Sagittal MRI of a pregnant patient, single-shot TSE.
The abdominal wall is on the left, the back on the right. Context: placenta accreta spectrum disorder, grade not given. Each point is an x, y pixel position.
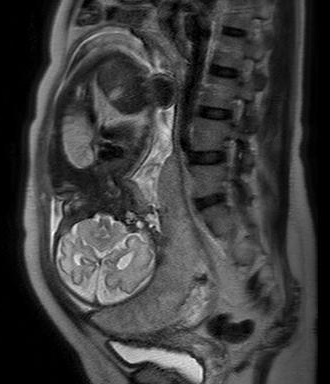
Fetal trunk: (109, 152).
Fetal brain: (101, 235) and (69, 254).
Placenta: (188, 259).
Subcutaneous fat: (290, 359).